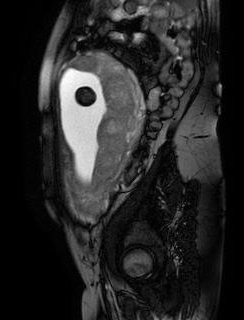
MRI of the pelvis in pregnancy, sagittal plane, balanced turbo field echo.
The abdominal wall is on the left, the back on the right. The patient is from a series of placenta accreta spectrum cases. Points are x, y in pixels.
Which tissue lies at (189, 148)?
Gluteal muscle.
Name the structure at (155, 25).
Maternal bowel.
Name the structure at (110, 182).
Placenta.
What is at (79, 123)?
Amniotic fluid.